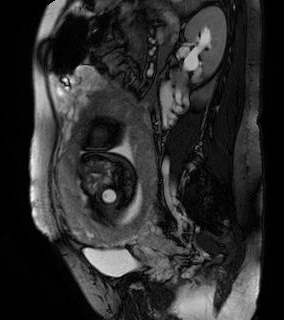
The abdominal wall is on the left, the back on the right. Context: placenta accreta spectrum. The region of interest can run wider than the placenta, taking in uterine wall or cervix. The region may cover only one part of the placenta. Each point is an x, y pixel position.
Sagittal MRI of the gravid uterus, balanced SSFP.
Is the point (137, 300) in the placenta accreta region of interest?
No.
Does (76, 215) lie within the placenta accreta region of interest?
Yes, it is inside.